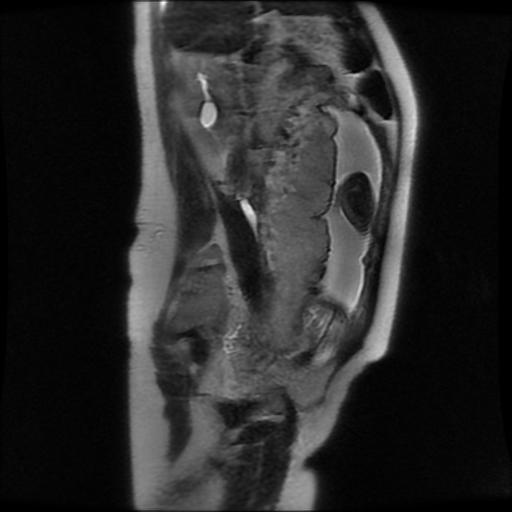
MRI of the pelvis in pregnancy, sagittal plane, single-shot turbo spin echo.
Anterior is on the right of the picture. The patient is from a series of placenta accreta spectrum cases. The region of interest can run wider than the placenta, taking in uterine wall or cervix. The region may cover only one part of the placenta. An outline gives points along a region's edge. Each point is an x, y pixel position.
- From top to bottom the placental region of interest covers roughly 50% of the picture.
- It takes up about 5% of the picture's area.
Position of the placental region of interest: outline (330, 88) (297, 102) (280, 126) (267, 171) (262, 256) (268, 288) (247, 323) (260, 344) (299, 346) (302, 304) (327, 266) (328, 232) (324, 220) (314, 217) (330, 187) (335, 126) (318, 107) (344, 100).